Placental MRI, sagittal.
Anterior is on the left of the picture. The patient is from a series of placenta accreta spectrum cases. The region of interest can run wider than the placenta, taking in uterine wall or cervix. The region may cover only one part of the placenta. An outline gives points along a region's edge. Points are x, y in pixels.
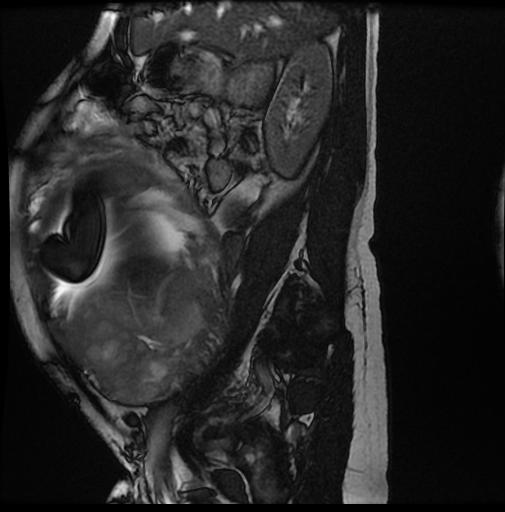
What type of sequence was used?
Balanced turbo field echo.
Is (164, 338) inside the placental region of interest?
Yes.
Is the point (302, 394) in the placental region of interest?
No, it is outside.
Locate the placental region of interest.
Placental region of interest: outline (208, 256) (221, 257) (225, 325) (207, 366) (156, 405) (129, 406) (104, 395) (56, 328) (105, 288) (155, 292) (182, 263).